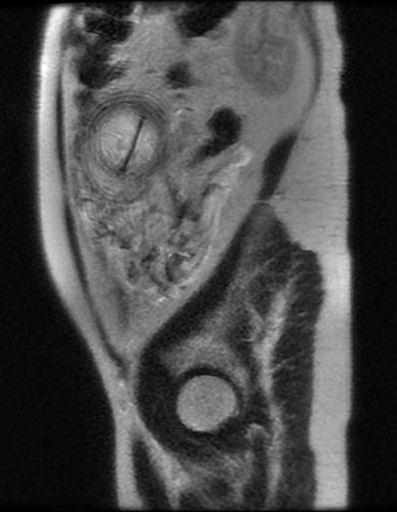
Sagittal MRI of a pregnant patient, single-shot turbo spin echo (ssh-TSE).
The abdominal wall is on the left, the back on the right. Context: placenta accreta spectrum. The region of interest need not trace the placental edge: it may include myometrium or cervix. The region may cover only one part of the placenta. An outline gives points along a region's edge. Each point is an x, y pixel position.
- The placental region of interest fills about 6% of the picture.
Position of the placental region of interest: outline 242,141 216,183 204,253 190,274 160,294 117,282 80,214 76,175 115,203 156,181 179,142 179,155 197,168.